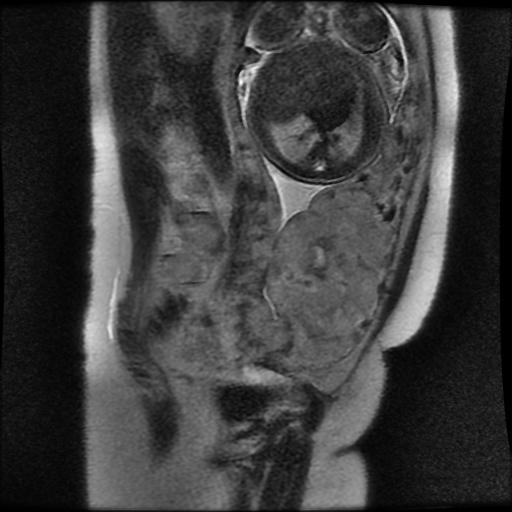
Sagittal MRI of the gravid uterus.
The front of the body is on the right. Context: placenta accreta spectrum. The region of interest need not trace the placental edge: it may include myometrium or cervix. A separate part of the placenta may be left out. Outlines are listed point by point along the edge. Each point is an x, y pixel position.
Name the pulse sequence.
Single-shot TSE.
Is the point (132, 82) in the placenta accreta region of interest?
No.
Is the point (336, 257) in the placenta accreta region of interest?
Yes, it lies within the region.
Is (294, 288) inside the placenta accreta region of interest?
Yes, it lies within the region.
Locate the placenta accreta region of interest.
Placenta accreta region of interest: outline 229,93 239,166 231,319 259,362 325,368 365,332 381,302 406,190 334,187 317,194 310,210 286,220 279,237 273,184.